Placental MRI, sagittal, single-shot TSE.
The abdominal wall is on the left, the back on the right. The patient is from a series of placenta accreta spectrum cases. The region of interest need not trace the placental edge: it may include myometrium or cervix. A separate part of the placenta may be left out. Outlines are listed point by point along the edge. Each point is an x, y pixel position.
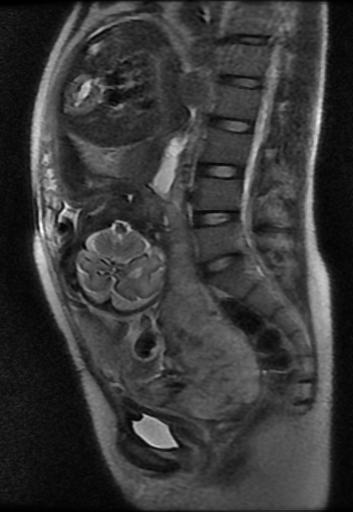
Position of the region of interest for placenta accreta: outline 188,161 185,236 195,270 261,375 257,402 230,436 205,444 102,377 70,313 94,318 123,348 129,367 147,378 177,365 160,307 169,276 170,197.
Measurements: The region takes up about 9% of the picture's area.